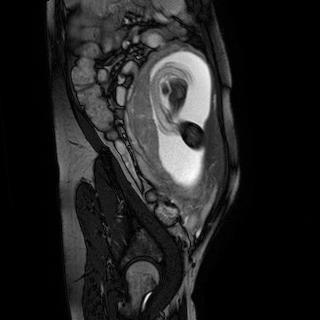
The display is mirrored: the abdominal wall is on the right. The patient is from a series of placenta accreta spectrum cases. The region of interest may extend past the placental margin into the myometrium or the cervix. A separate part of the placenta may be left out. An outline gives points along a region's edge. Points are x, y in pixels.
Placental MRI, sagittal, balanced SSFP.
{"region of interest for placenta accreta": "outline (179, 40) (168, 41) (151, 54) (133, 80) (123, 119) (127, 143) (148, 182) (171, 201) (192, 211) (205, 204) (217, 192) (216, 183) (205, 165) (202, 178) (194, 188) (179, 186) (166, 177) (159, 161) (149, 106) (147, 76) (153, 61) (163, 54) (179, 49) (193, 50) (204, 59) (195, 47)"}
The region fills about 4% of the picture.